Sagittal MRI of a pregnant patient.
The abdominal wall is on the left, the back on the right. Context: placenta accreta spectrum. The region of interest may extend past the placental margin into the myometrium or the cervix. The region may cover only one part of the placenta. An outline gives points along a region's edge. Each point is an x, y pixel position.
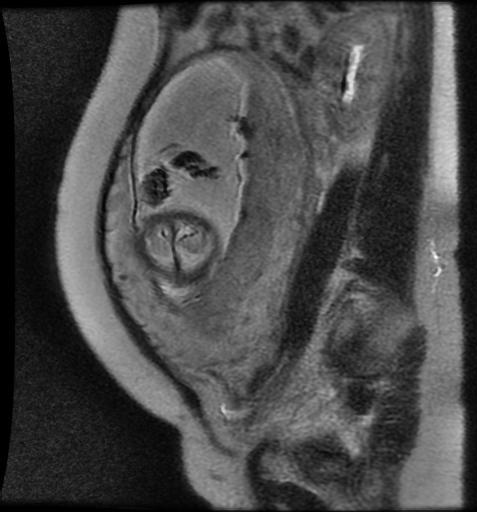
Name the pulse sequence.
Single-shot TSE.
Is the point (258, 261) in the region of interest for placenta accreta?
Yes, it lies within the region.
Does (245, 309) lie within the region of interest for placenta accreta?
Yes.
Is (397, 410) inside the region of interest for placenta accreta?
No, it lies outside the region.
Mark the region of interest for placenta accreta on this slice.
Region of interest for placenta accreta: outline 245,57 278,79 305,145 310,186 278,310 274,362 238,400 165,350 133,318 111,273 105,216 110,182 138,128 137,241 154,288 177,310 192,311 208,292 245,197.